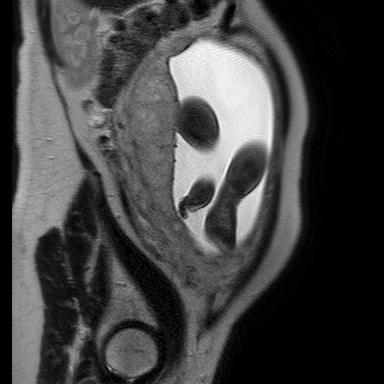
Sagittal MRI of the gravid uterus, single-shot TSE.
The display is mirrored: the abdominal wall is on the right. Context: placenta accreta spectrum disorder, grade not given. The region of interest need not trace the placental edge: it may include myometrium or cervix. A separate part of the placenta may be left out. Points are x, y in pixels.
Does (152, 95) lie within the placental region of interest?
Yes.
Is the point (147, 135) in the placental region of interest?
Yes, it lies within the region.
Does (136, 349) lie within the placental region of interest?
No, it is outside.